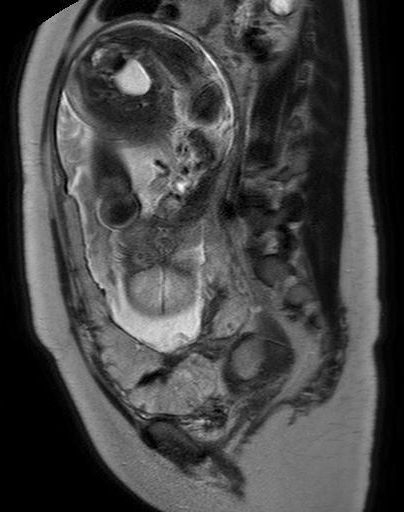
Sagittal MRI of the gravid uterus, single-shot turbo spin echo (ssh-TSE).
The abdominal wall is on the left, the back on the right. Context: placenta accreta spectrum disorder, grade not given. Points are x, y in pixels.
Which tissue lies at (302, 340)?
Gluteal muscle.
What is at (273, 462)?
Subcutaneous fat.
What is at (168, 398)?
Placenta.
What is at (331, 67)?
Paraspinal muscle.
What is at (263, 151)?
Iliopsoas muscle.